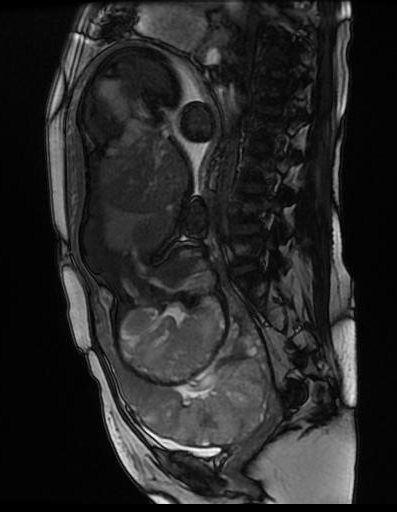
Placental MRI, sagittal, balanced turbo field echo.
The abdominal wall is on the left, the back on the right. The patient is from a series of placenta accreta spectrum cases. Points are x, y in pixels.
Position of the maternal vertebral body: (269, 104).
Position of the fetal trunk: (149, 142).
Position of the placenta: (228, 380) and (164, 424).
Position of the subcutaneous fat: (316, 465).